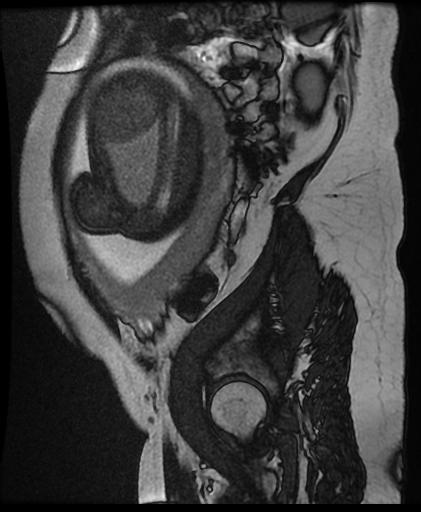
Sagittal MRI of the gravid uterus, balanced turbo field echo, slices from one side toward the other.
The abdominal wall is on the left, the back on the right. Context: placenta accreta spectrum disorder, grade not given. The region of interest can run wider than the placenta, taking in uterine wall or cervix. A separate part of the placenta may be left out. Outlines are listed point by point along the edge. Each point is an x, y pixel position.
Image 1: region of interest for placenta accreta, outline (191, 84) (203, 88) (228, 120) (228, 149) (234, 159) (228, 196) (203, 253) (163, 305) (127, 316) (115, 312) (96, 294) (80, 262) (73, 238) (75, 224) (107, 275) (127, 287) (138, 285) (162, 264) (194, 212) (202, 176) (202, 119).
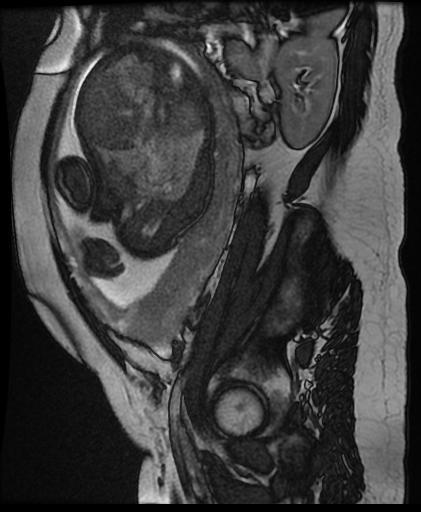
Image 2: region of interest, outline (202, 60) (231, 101) (242, 157) (238, 204) (209, 280) (177, 338) (160, 349) (114, 333) (95, 313) (71, 275) (55, 206) (88, 285) (120, 308) (142, 298) (165, 274) (176, 246) (207, 209) (216, 182) (216, 119).
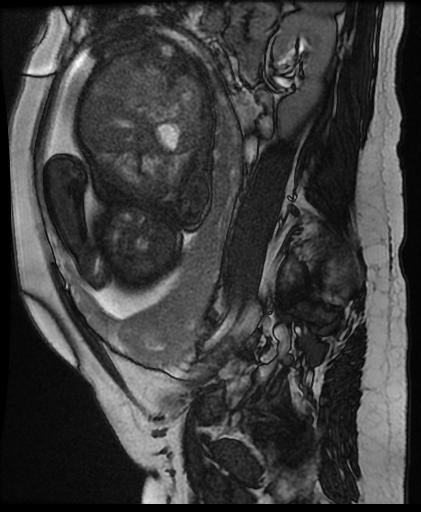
Image 3: region of interest, outline (223, 94) (236, 121) (242, 152) (241, 181) (209, 311) (208, 328) (193, 353) (164, 371) (152, 370) (108, 348) (86, 322) (63, 256) (76, 283) (92, 304) (112, 317) (138, 313) (163, 295) (172, 284) (217, 194) (218, 125).
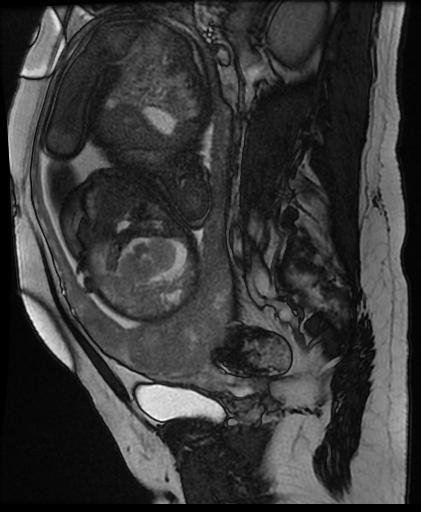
Image 4: region of interest, outline (223, 106) (228, 165) (225, 240) (232, 306) (215, 358) (222, 374) (254, 383) (245, 395) (188, 383) (165, 384) (110, 355) (76, 317) (33, 198) (36, 159) (47, 216) (57, 240) (80, 287) (113, 320) (128, 329) (172, 318) (197, 288) (203, 232) (219, 172) (217, 130).
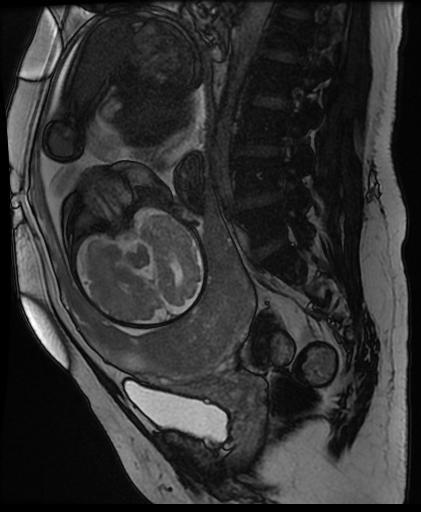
Image 5: region of interest, outline (31, 158) (48, 222) (80, 293) (101, 320) (135, 338) (176, 325) (200, 303) (209, 282) (209, 187) (254, 293) (241, 352) (244, 367) (265, 380) (266, 399) (256, 419) (240, 422) (201, 398) (156, 388) (110, 362) (85, 340) (67, 309) (38, 225).
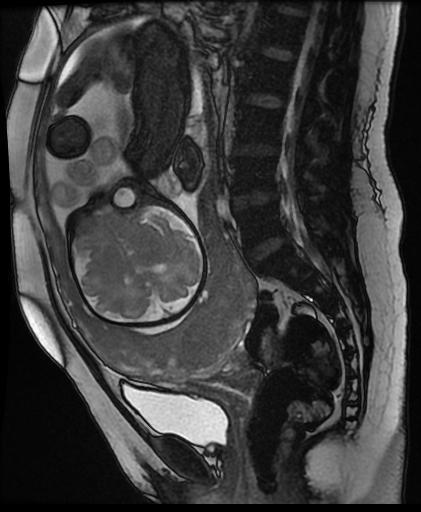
Image 6: region of interest, outline (218, 163) (225, 225) (254, 277) (254, 316) (245, 345) (265, 369) (238, 414) (186, 391) (132, 379) (102, 361) (71, 322) (52, 270) (50, 250) (51, 225) (59, 226) (68, 270) (85, 309) (147, 337) (175, 330) (195, 308) (206, 279) (207, 252) (198, 206).
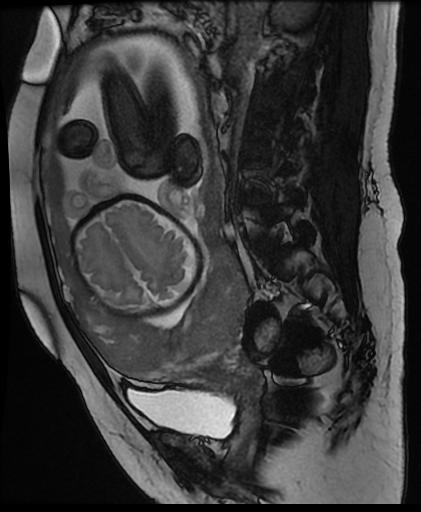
Image 7: region of interest, outline (208, 133) (224, 190) (228, 234) (247, 286) (239, 349) (260, 373) (253, 385) (230, 398) (184, 384) (138, 379) (108, 365) (67, 299) (51, 240) (41, 173) (40, 150) (45, 143) (56, 161) (74, 263) (92, 297) (121, 321) (167, 327) (197, 296) (205, 270) (198, 191).
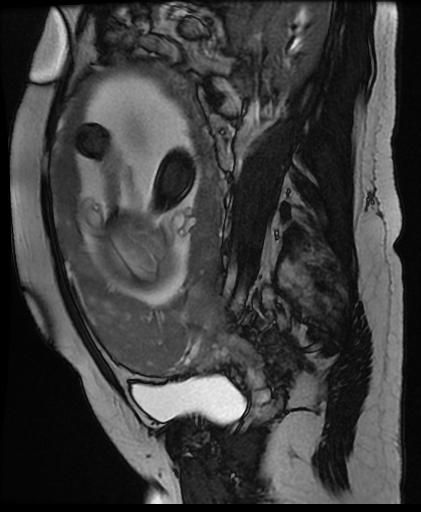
Image 8: region of interest, outline (90, 81) (76, 136) (75, 211) (86, 250) (110, 282) (145, 303) (165, 306) (182, 289) (203, 185) (189, 116) (197, 103) (208, 118) (222, 177) (221, 296) (237, 340) (225, 372) (162, 378) (134, 370) (111, 357) (89, 325) (57, 244) (50, 151) (59, 122).
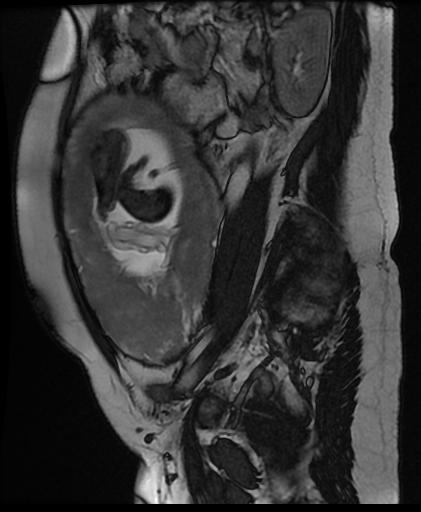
Image 9: region of interest, outline (152, 111) (190, 133) (216, 181) (221, 206) (206, 299) (192, 333) (162, 365) (126, 352) (101, 327) (80, 286) (64, 202) (63, 157) (73, 133) (101, 119) (88, 151) (98, 226) (120, 265) (144, 279) (161, 274) (180, 209) (181, 170) (152, 129).
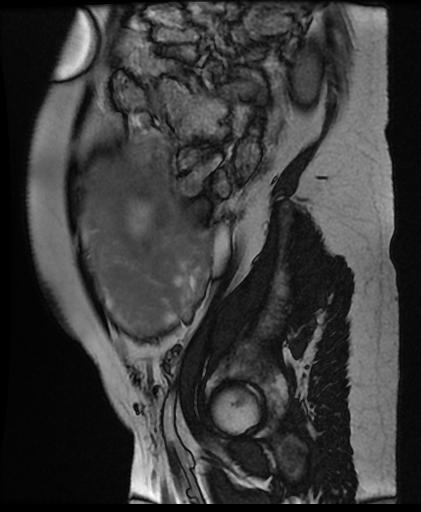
Image 10: region of interest, outline (100, 154) (131, 158) (144, 189) (123, 209) (130, 235) (147, 242) (164, 186) (193, 223) (209, 225) (212, 249) (192, 320) (136, 336) (115, 315) (82, 231) (86, 169).